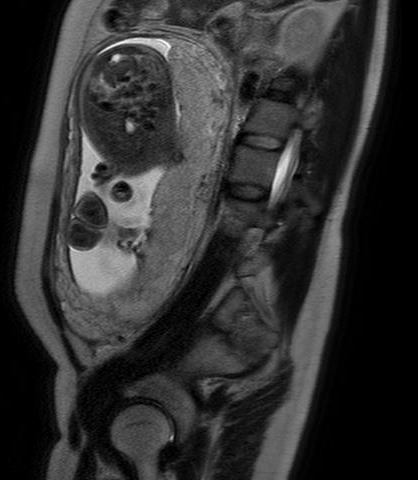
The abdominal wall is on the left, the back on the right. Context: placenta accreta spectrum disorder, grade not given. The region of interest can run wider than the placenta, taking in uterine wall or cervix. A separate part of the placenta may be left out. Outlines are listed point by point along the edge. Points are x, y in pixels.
MRI of the pelvis in pregnancy, sagittal plane, single-shot TSE.
Placenta accreta region of interest: outline 177,33 199,41 225,62 234,86 204,230 183,273 149,323 126,338 94,341 108,303 139,279 157,190 169,168 183,157 183,108 170,62.
The region takes up about 7% of the picture's area. At its thickest the region measures about 20% of its long extent.